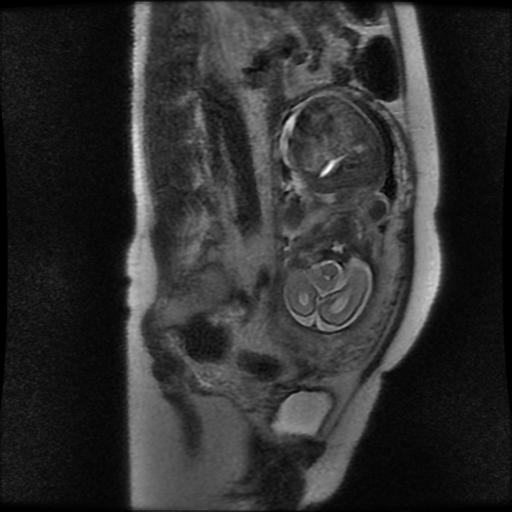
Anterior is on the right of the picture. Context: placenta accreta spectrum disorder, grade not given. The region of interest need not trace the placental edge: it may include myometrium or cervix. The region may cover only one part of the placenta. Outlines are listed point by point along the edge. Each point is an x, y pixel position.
Sagittal MRI of the gravid uterus, single-shot turbo spin echo (ssh-TSE).
- The region of interest for placenta accreta spans about 35% of the picture's height.
Position of the region of interest for placenta accreta: outline (400, 202) (382, 242) (380, 274) (366, 317) (347, 334) (319, 339) (296, 329) (285, 318) (273, 296) (273, 323) (281, 350) (299, 366) (316, 370) (348, 367) (368, 349) (392, 307) (401, 281).